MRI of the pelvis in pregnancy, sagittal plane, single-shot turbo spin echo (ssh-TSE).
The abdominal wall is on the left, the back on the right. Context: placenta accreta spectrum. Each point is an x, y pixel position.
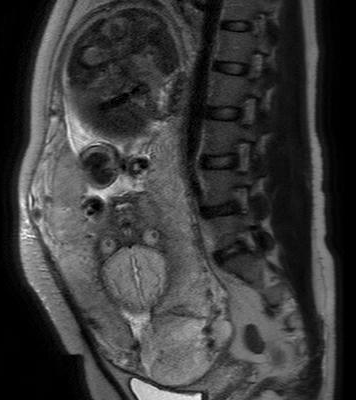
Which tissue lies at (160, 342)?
Placenta.
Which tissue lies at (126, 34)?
Fetal trunk.
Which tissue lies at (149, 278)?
Fetal brain.